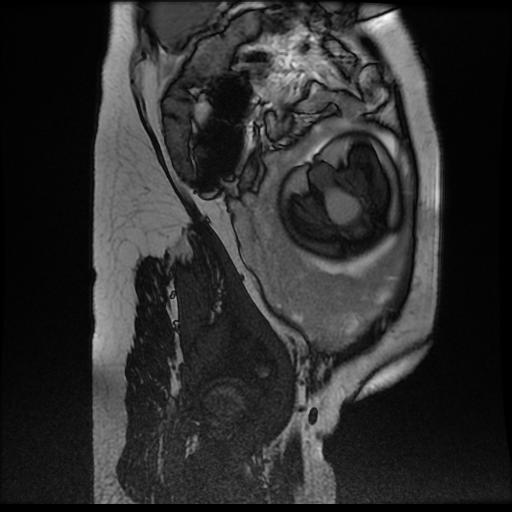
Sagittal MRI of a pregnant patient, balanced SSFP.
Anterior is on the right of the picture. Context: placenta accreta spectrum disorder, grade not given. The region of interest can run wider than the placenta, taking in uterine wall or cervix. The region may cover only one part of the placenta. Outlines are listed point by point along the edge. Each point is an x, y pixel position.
From top to bottom the placental region of interest covers roughly 45% of the picture. It fills about 5% of the picture.
{"placental region of interest": "outline 314,131 273,155 257,188 227,209 237,226 241,260 262,283 276,315 306,332 316,347 333,351 352,341 390,294 413,223 412,187 408,171 404,225 371,266 348,276 309,270 291,248 275,203 293,159 316,141"}